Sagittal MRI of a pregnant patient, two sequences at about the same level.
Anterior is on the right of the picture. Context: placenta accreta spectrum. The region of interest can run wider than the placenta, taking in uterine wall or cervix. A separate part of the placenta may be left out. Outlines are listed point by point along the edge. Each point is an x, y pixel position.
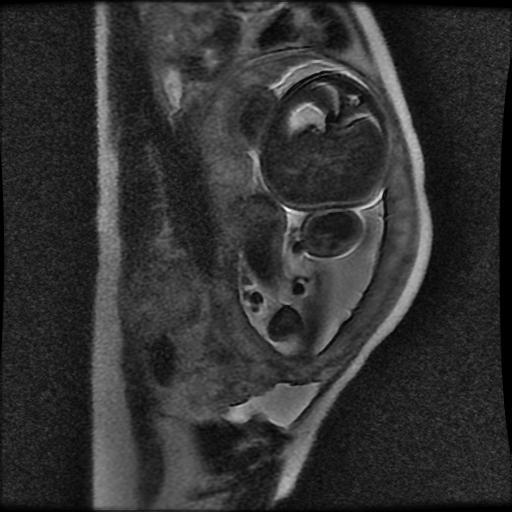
Image 1, single-shot fast spin echo: placental region of interest, outline (284, 55) (254, 60) (232, 74) (207, 106) (198, 140) (212, 223) (214, 328) (251, 376) (271, 383) (311, 377) (360, 343) (383, 319) (411, 255) (409, 187) (401, 139) (394, 179) (388, 190) (379, 266) (336, 338) (317, 358) (283, 358) (246, 318) (241, 308) (239, 261) (229, 215) (243, 191) (248, 170) (229, 140) (224, 117) (235, 99) (285, 67).
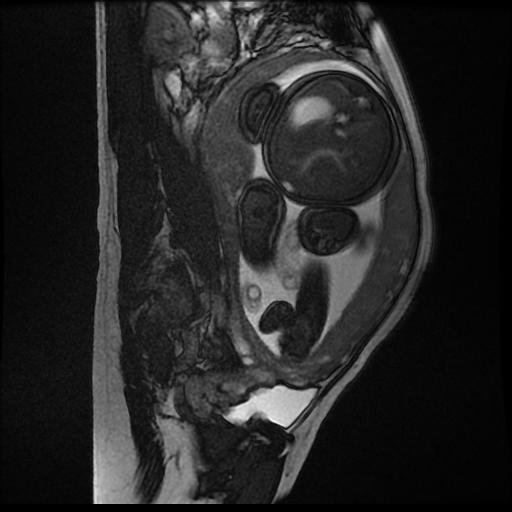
Image 2, balanced steady-state free precession: region of interest, outline (319, 49) (282, 52) (237, 73) (213, 100) (201, 131) (200, 163) (214, 198) (228, 270) (227, 331) (248, 379) (267, 386) (280, 381) (299, 387) (331, 373) (386, 316) (414, 261) (419, 216) (405, 158) (388, 188) (374, 259) (342, 318) (309, 360) (273, 355) (243, 310) (237, 294) (238, 237) (232, 193) (244, 177) (250, 151) (234, 124) (235, 105) (247, 89) (284, 68) (341, 57).